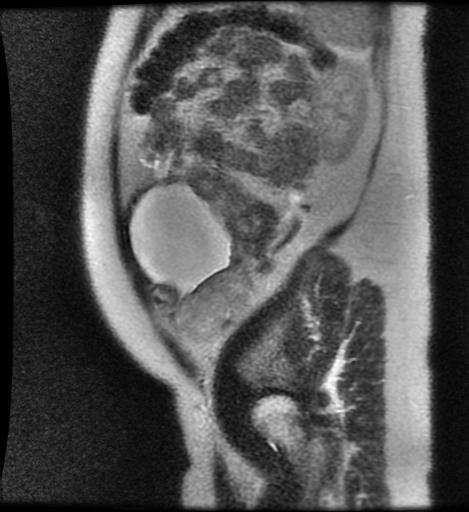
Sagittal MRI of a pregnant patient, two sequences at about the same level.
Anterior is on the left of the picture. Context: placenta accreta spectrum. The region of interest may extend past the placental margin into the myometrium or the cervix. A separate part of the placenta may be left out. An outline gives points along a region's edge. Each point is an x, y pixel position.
Image 1, single-shot fast spin echo: placental region of interest, outline (235, 265) (244, 279) (242, 309) (215, 338) (192, 334) (153, 289) (160, 285) (175, 296) (179, 305) (216, 275).
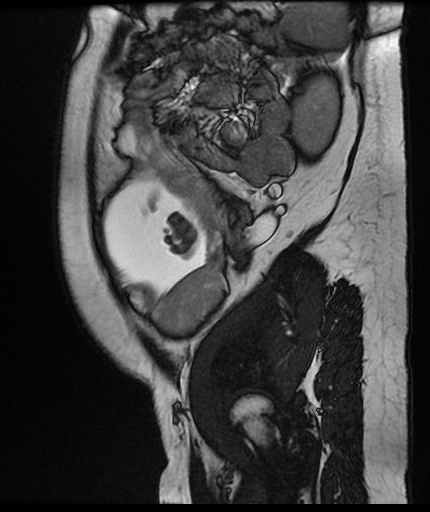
Image 2, balanced steady-state free precession: region of interest, outline (208, 229) (220, 236) (223, 297) (188, 337) (167, 333) (153, 320) (155, 307) (182, 280) (203, 267) (208, 253).